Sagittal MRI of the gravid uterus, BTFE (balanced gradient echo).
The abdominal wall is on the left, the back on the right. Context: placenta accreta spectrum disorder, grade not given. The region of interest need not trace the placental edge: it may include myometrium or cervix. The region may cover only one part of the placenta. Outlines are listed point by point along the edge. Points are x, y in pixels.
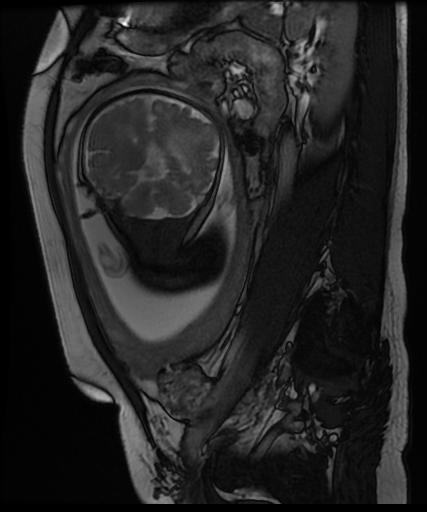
Position of the region of interest for placenta accreta: outline 79,114 69,145 71,193 91,267 114,314 133,334 152,345 164,344 193,327 224,286 234,257 236,236 236,191 232,170 235,149 240,166 250,219 252,254 232,317 214,343 200,355 165,366 146,381 118,357 105,334 76,257 60,194 57,161 63,131 71,117.
Measurements: The region spans about 50% of the picture's height. It takes up about 4% of the picture's area.